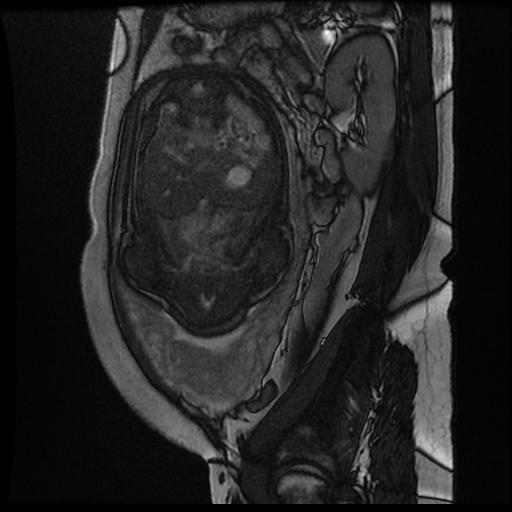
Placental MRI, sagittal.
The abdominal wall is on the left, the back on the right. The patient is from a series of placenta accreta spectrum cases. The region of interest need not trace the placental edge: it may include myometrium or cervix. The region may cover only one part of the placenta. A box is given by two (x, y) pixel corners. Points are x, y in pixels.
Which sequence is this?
BTFE (balanced gradient echo).
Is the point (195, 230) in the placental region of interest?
No.
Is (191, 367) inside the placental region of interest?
Yes, it is inside.
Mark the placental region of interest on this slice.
Placental region of interest: box (143, 319)-(267, 413).